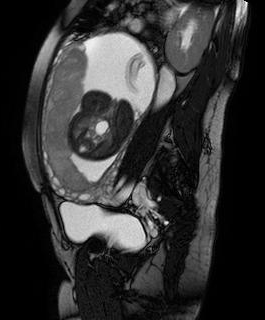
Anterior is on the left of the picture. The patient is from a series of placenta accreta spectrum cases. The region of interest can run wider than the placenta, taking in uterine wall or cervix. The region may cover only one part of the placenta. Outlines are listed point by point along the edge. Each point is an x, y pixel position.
Placental MRI, sagittal, balanced turbo field echo.
- From top to bottom the placenta accreta region of interest covers roughly 50% of the picture.
Position of the placenta accreta region of interest: outline 70,46 83,53 85,65 78,102 63,126 68,159 91,183 120,161 104,202 83,204 59,196 50,186 42,160 41,120 49,74 55,56.